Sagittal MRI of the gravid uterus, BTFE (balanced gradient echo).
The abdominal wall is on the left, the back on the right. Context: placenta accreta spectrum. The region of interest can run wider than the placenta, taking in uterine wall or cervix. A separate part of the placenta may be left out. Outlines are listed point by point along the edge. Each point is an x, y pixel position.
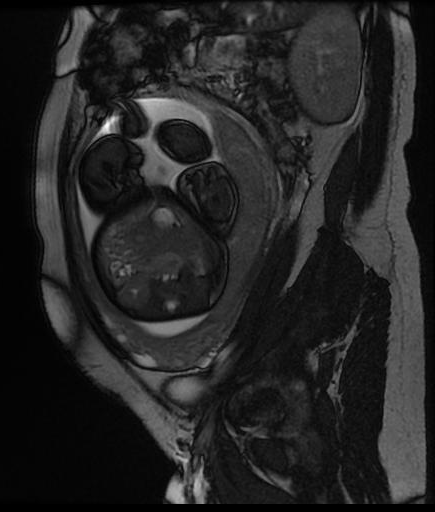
The placental region of interest fills about 6% of the picture.
{"placental region of interest": "outline 222,100 265,136 282,191 279,226 237,318 211,362 183,370 142,365 120,347 97,314 81,281 82,256 84,251 95,283 112,308 150,336 170,338 184,333 211,313 228,288 232,242 244,196 217,134 214,113"}